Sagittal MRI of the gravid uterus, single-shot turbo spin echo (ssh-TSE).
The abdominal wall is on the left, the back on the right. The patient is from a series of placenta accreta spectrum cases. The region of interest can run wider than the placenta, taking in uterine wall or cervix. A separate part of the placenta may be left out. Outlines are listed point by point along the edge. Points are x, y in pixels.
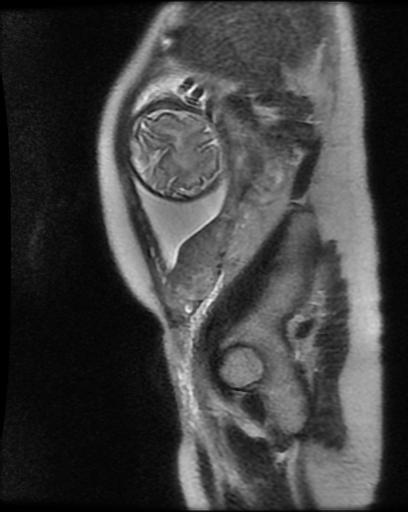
Placenta accreta region of interest: outline 219,218 231,219 221,264 206,296 173,321 163,298 163,282 174,268 179,248.
The region spans about 20% of the picture's height.